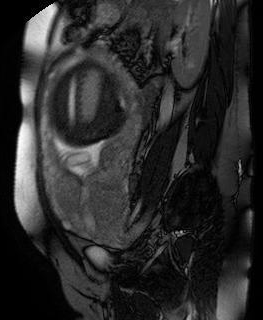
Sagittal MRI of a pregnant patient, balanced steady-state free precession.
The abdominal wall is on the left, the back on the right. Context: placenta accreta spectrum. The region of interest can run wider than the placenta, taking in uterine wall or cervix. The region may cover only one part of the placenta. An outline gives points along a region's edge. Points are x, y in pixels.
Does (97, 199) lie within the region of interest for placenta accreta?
Yes, it lies within the region.
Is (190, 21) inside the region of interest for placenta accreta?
No.
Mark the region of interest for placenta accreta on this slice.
Region of interest for placenta accreta: outline 134,86 141,128 129,175 128,217 120,243 107,246 67,229 56,215 44,189 42,145 47,128 59,159 78,178 85,179 97,167 103,147 126,125 125,91.